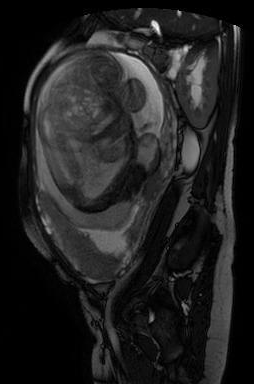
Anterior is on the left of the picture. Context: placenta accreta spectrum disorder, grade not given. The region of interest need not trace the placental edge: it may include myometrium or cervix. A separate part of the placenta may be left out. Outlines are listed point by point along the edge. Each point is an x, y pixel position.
Sagittal MRI of the gravid uterus, balanced steady-state free precession.
Position of the placental region of interest: outline 168,124 175,127 175,159 139,248 125,272 109,282 96,284 84,279 68,264 42,227 36,200 39,187 50,203 95,248 118,256 128,248 131,222 149,181 160,168 161,137.
- The region spans about 40% of the picture's height.